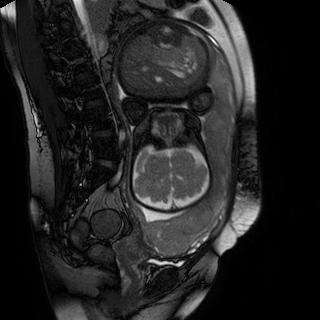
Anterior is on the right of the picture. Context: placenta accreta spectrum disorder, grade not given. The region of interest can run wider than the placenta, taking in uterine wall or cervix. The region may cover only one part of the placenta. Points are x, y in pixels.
Sagittal MRI of the gravid uterus.
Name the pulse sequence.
BTFE (balanced gradient echo).
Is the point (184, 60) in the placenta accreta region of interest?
No.
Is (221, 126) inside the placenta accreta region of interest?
Yes, it is inside.
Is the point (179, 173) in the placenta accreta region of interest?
No.